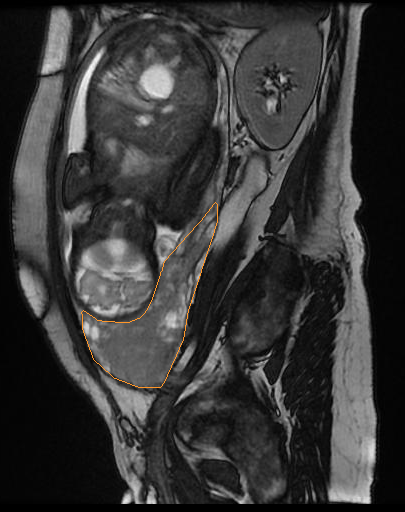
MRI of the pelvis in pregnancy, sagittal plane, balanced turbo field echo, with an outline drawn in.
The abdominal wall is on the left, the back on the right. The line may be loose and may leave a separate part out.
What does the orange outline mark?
The region of interest for placenta accreta. It spans about 35% of the picture's height. It is at most about 30% as thick as it is long.